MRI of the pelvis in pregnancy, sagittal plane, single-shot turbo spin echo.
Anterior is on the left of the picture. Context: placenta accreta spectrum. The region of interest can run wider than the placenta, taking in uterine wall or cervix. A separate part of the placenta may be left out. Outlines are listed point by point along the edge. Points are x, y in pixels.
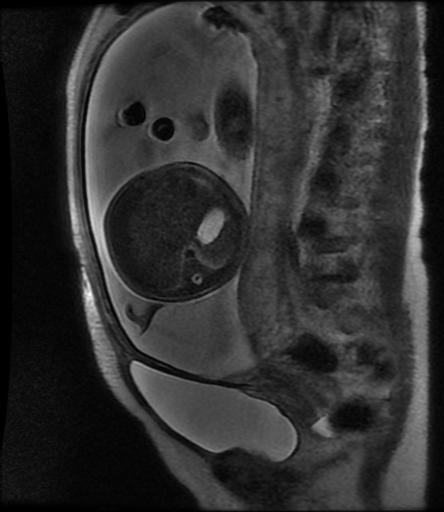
At its thickest the placenta accreta region of interest measures about 15% of its long extent.
Position of the placenta accreta region of interest: outline (264, 33) (286, 34) (300, 75) (304, 128) (283, 232) (283, 274) (296, 321) (285, 354) (329, 378) (337, 392) (327, 413) (302, 425) (282, 403) (232, 383) (257, 365) (239, 296) (258, 153) (253, 39).